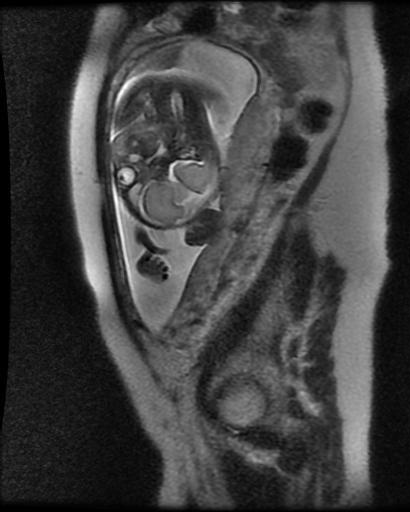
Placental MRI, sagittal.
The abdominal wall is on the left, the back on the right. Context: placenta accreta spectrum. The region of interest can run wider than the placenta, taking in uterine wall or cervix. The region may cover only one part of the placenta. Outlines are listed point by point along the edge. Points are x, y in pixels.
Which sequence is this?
Single-shot turbo spin echo (ssh-TSE).
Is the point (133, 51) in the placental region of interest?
No.
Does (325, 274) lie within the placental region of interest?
No, it is outside.
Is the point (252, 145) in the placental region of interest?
Yes, it is inside.
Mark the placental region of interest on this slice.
Placental region of interest: outline (265, 93) (277, 96) (278, 128) (224, 289) (191, 342) (165, 338) (191, 273) (222, 230) (222, 184) (233, 135) (244, 110).